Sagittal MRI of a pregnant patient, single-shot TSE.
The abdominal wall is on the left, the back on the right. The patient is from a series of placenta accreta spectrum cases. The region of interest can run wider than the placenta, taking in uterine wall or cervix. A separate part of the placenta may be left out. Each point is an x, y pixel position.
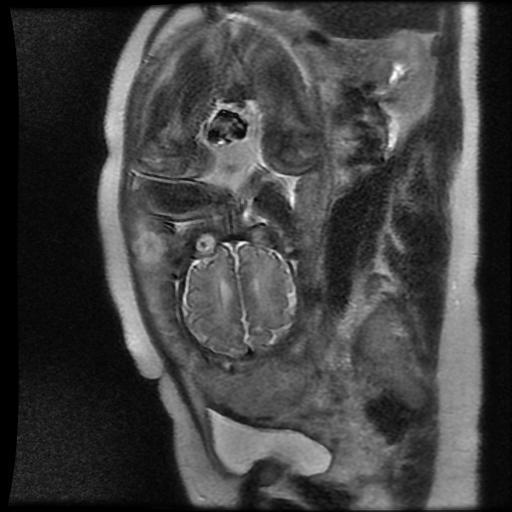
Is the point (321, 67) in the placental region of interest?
No, it is outside.
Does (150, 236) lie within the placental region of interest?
Yes.